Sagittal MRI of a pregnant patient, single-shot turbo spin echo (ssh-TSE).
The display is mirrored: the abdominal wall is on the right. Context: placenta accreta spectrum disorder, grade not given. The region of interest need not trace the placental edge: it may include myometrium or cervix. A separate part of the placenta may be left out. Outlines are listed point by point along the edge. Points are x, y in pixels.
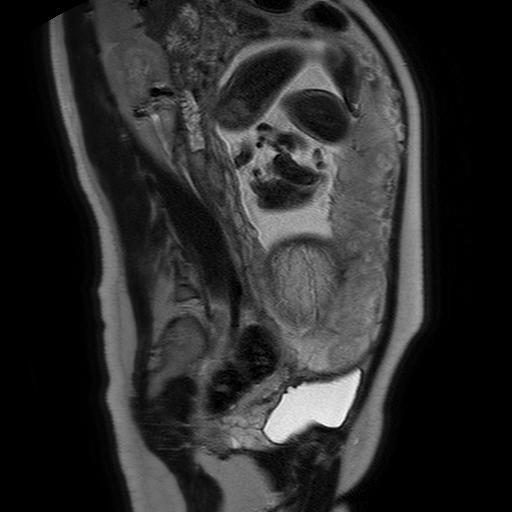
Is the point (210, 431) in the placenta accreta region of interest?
No, it is outside.
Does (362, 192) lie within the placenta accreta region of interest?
Yes.
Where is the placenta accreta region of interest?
Placenta accreta region of interest: outline (366, 72) (362, 117) (341, 162) (332, 213) (347, 258) (346, 287) (317, 329) (294, 329) (265, 308) (291, 368) (310, 373) (336, 373) (358, 363) (380, 334) (387, 307) (404, 136).